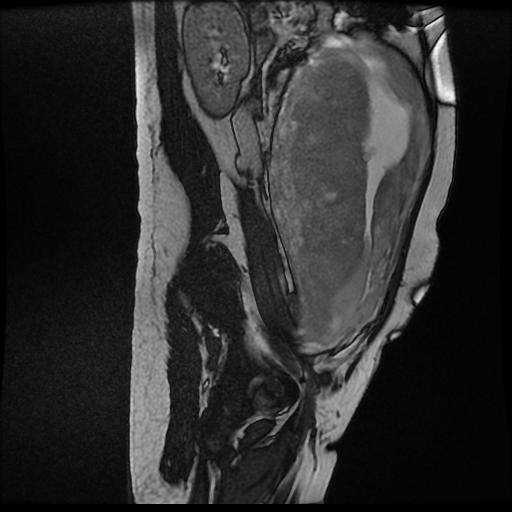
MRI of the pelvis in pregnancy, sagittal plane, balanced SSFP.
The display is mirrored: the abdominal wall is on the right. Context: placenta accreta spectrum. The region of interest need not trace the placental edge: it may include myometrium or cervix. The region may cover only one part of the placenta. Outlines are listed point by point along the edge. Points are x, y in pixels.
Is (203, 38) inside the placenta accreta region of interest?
No, it lies outside the region.
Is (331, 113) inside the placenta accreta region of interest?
Yes, it lies within the region.
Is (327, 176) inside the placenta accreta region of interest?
Yes.
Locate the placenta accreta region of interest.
Placenta accreta region of interest: outline 381,44 366,47 388,65 388,80 412,107 412,137 376,195 369,285 361,304 369,259 360,153 366,88 341,48 314,51 298,64 265,151 272,213 295,284 295,344 309,355 337,352 377,315 427,166 421,83 407,61.